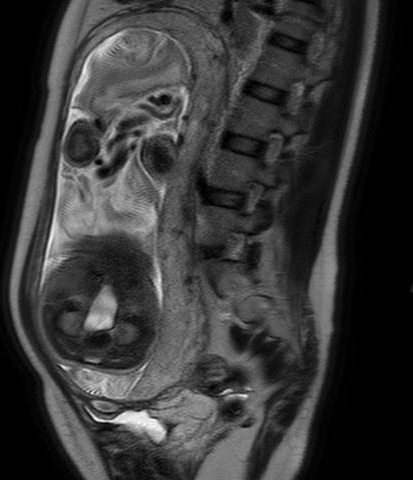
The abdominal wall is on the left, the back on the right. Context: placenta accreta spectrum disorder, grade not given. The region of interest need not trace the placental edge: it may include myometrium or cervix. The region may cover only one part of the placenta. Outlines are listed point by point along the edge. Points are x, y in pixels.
MRI of the pelvis in pregnancy, sagittal plane, single-shot TSE.
Region of interest for placenta accreta: outline 147,5 178,7 203,17 222,39 228,63 221,100 195,180 195,255 204,319 199,359 186,384 146,400 126,400 160,348 165,286 158,235 163,200 179,164 188,126 195,87 194,57 185,42 163,27 149,24 122,27 83,55 83,45 100,24.
- From top to bottom the region covers roughly 80% of the picture.